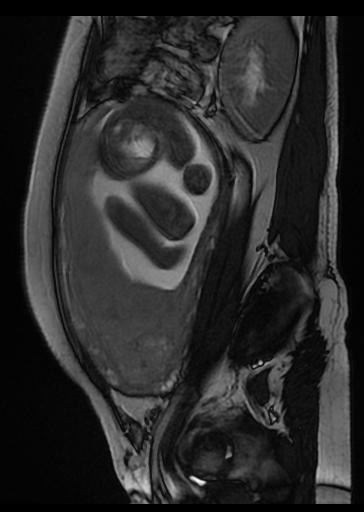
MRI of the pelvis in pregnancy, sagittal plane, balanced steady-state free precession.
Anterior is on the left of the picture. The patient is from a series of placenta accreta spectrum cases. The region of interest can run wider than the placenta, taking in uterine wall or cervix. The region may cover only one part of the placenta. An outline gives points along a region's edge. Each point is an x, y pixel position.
Region of interest for placenta accreta: outline (91, 126) (87, 182) (100, 230) (123, 276) (168, 291) (184, 281) (199, 250) (211, 247) (178, 372) (171, 389) (159, 395) (132, 395) (113, 388) (95, 368) (69, 315) (61, 188) (68, 161) (81, 135).
Measurements: The region takes up about 9% of the picture's area.